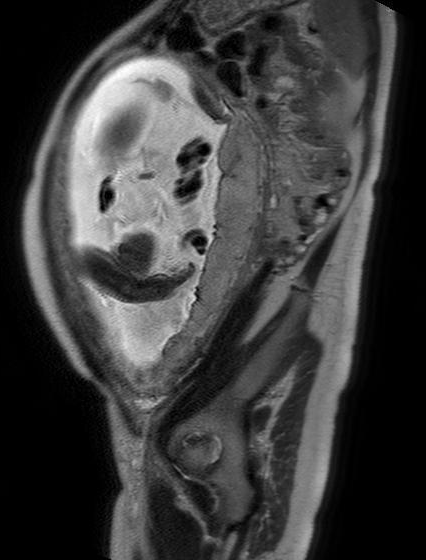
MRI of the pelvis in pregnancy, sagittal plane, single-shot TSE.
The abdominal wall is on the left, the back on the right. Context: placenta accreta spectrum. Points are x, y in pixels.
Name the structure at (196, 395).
Iliopsoas muscle.
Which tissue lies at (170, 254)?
Amniotic fluid.
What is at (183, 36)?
Maternal bowel.
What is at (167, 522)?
Hip or thigh muscle.
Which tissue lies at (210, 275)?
Placenta.